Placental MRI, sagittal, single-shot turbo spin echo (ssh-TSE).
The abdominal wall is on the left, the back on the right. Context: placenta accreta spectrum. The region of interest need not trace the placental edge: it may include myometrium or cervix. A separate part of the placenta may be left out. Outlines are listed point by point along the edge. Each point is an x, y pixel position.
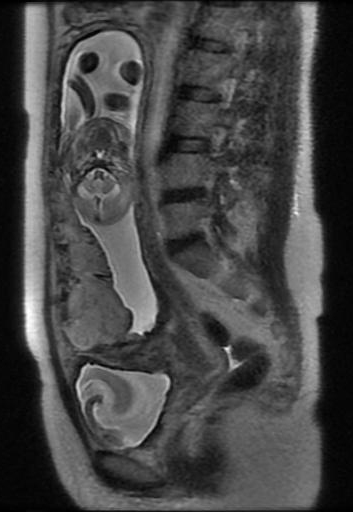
Placental region of interest: outline 55,175 103,252 118,301 132,321 127,334 146,334 156,322 157,292 137,226 143,190 172,274 223,351 219,375 93,364 73,350 55,311 47,200.
From top to bottom the region covers roughly 40% of the picture. It fills about 9% of the picture.